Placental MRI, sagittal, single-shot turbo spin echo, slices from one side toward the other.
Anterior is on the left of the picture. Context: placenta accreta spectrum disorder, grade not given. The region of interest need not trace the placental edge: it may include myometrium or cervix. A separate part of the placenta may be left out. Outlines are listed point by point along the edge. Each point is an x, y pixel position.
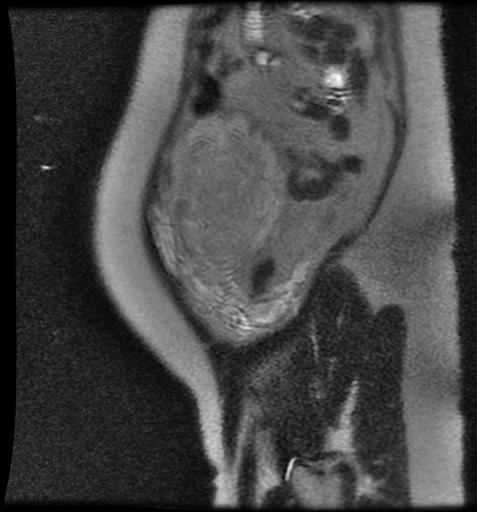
Image 1: placenta accreta region of interest, outline 209,119 245,120 278,158 280,188 236,266 224,276 193,282 161,254 160,189 174,153.
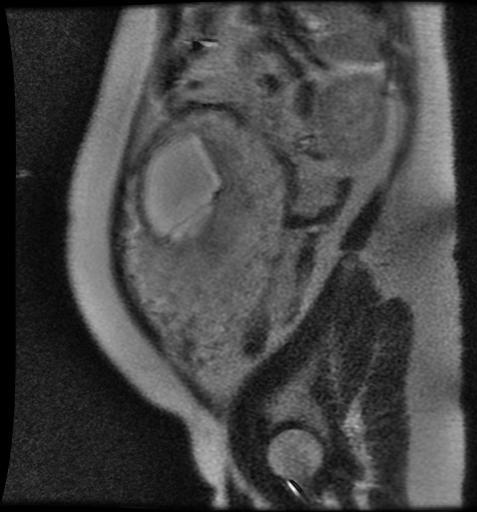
Image 2: region of interest, outline 218,108 237,112 264,135 286,169 287,186 266,283 237,348 213,359 185,354 156,331 120,262 120,244 124,196 138,160 145,227 164,237 195,235 219,172 196,141 169,134 189,113.
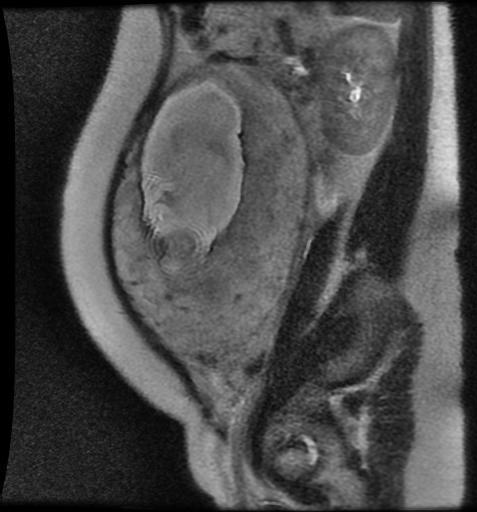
Image 3: region of interest, outline 216,67 266,79 294,112 312,163 290,297 265,337 224,368 178,352 129,299 114,262 111,227 120,173 137,139 143,224 163,270 198,266 220,245 242,182 236,99 214,82 176,88 198,69.
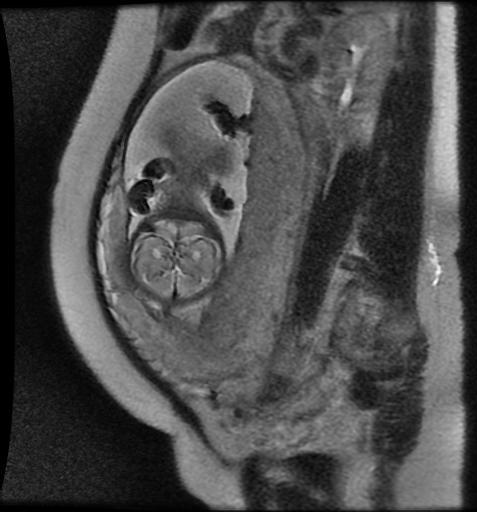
Image 4: region of interest, outline 273,79 301,139 300,220 270,371 255,393 222,400 155,370 120,327 105,297 95,236 117,159 136,290 158,317 196,324 236,254 252,105 259,85.
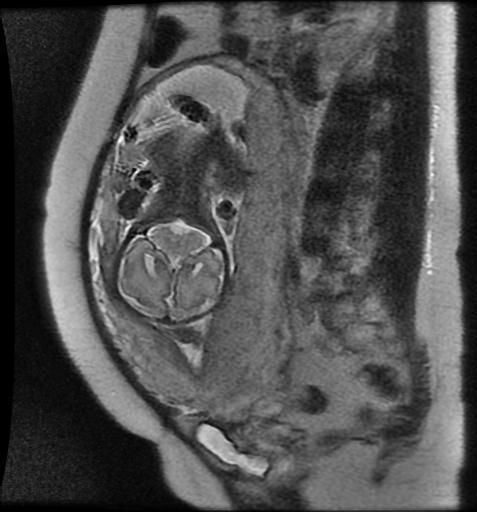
Image 5: region of interest, outline 266,85 282,93 294,158 290,353 280,402 263,419 290,428 298,444 289,454 261,456 237,448 211,422 168,403 139,379 97,314 90,251 113,143 114,296 200,373 208,323 231,281 247,198 245,117 255,91.
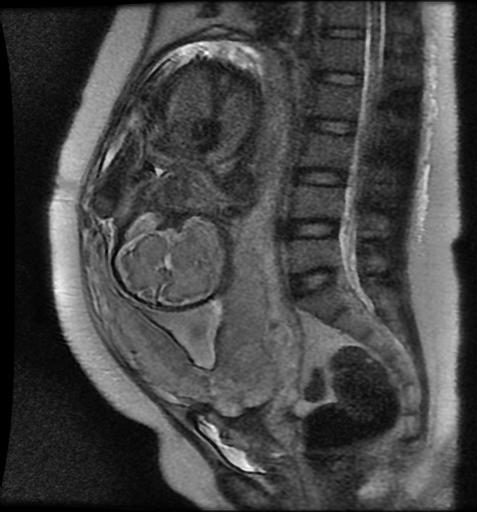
Image 6: region of interest, outline 275,187 276,270 300,335 286,403 290,435 275,454 255,456 221,442 204,402 172,401 122,359 86,284 84,255 95,229 100,256 122,295 199,368 212,369 235,274 236,239.
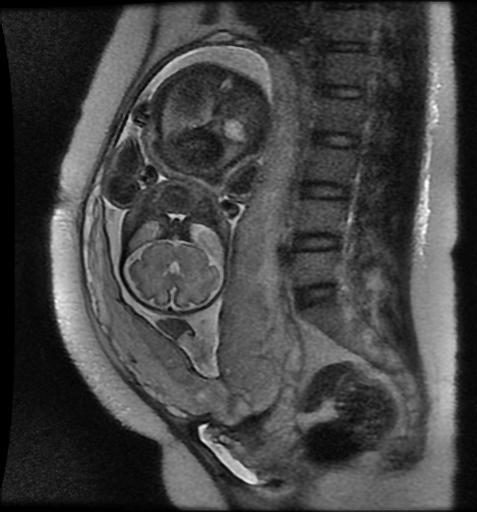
Image 7: region of interest, outline 275,49 288,65 298,92 296,149 283,218 280,276 286,302 299,322 302,363 292,417 297,432 294,453 287,463 260,473 230,457 217,441 207,440 208,414 194,419 181,417 122,361 92,308 85,286 86,216 88,199 95,191 109,268 119,296 177,348 198,375 211,383 222,380 223,309 234,239 264,171 275,133.
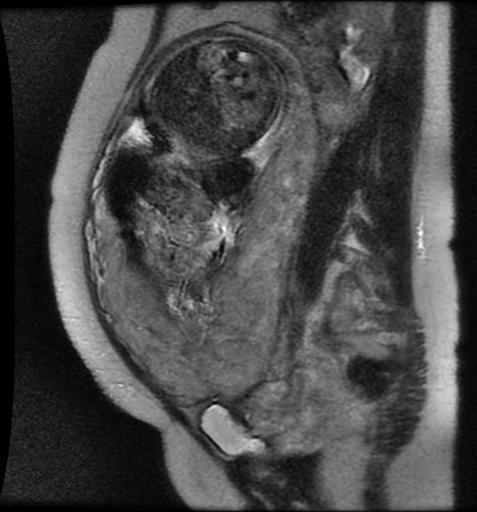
Image 8: region of interest, outline 307,85 314,128 280,308 287,390 274,413 257,418 235,415 216,400 192,405 160,387 106,321 84,238 94,197 99,184 120,256 181,327 204,336 214,284.
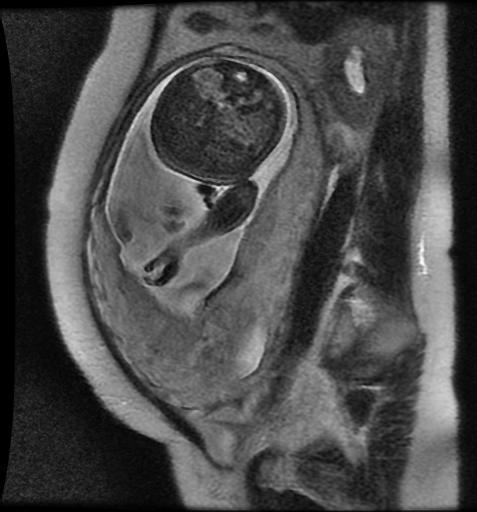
Image 9: region of interest, outline 305,99 322,135 322,159 272,372 250,420 180,406 138,375 108,332 90,274 93,234 104,229 122,264 166,308 203,322 234,375 250,372 267,323 258,312 208,298 229,275 253,212 295,151.
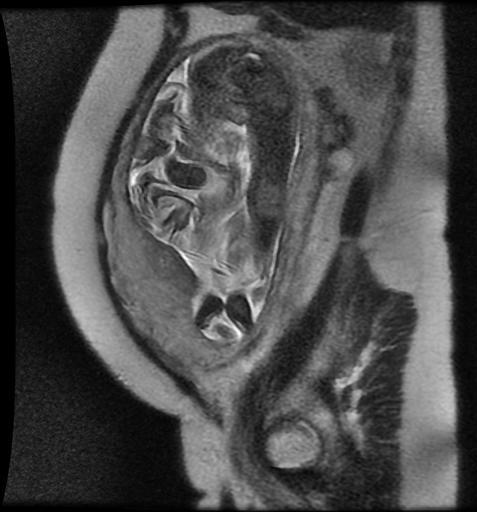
Image 10: region of interest, outline 319,130 322,174 310,218 278,317 260,341 229,365 200,367 149,337 124,304 104,252 104,199 129,132 129,208 194,272 196,319 222,343 239,340 259,313 279,261 293,169.
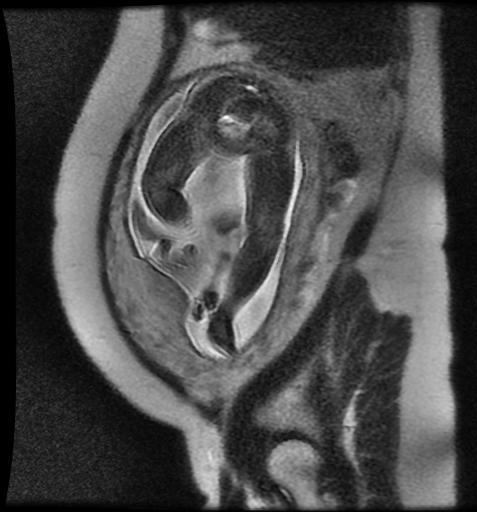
Image 11: region of interest, outline 308,149 322,185 307,235 286,342 271,362 238,384 213,387 169,372 141,347 124,322 107,276 105,227 123,186 125,241 141,260 183,289 186,333 203,355 213,360 235,359 258,335 279,289 286,237.
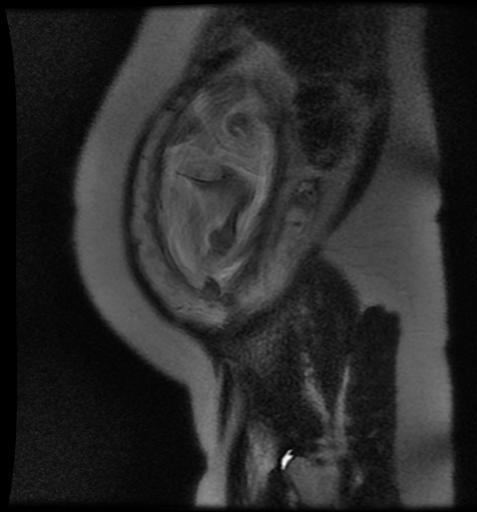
Image 12: region of interest, outline 170,107 176,109 155,165 154,221 168,263 198,293 223,297 256,255 287,180 292,128 306,166 307,225 286,275 246,310 215,320 171,307 140,257 136,170 151,124.